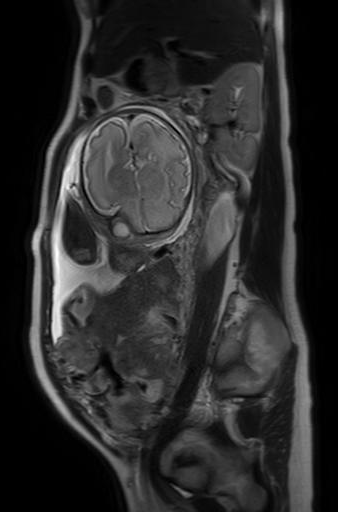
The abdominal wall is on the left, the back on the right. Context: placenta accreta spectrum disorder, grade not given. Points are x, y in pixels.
Placental MRI, sagittal, single-shot fast spin echo.
Position of the maternal kidney: (225, 105).
Position of the fetal brain: (160, 183).
Position of the amniotic fluid: (66, 272).
Position of the placenta: (163, 367) and (134, 416).
Position of the femoral head: (211, 467).